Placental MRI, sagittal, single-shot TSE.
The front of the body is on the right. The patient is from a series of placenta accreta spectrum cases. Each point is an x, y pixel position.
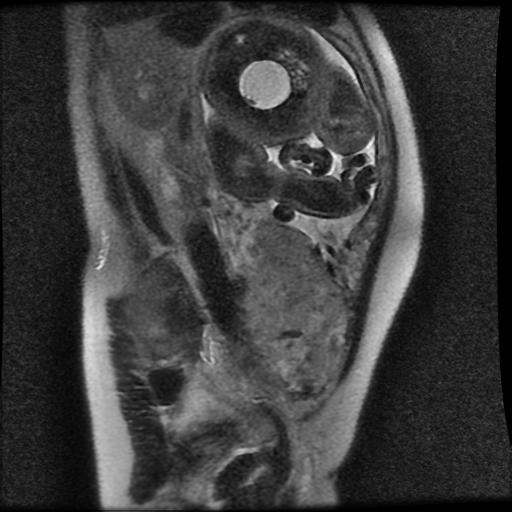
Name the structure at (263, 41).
Fetal trunk.
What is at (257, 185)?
Fetal limb.
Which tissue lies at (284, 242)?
Placenta.
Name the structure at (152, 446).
Gluteal muscle.
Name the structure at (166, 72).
Maternal kidney.